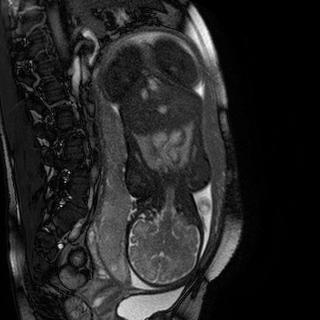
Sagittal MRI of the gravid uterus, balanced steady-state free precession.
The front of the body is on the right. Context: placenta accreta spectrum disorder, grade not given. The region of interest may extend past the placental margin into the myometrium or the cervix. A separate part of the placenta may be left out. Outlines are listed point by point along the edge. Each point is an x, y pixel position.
{"placenta accreta region of interest": "outline 94,88 102,168 87,247 96,271 77,292 77,299 99,312 118,302 131,284 123,250 128,196 120,175 124,160 121,127 116,113"}
The region is at most about 15% as thick as it is long. It takes up about 6% of the picture's area.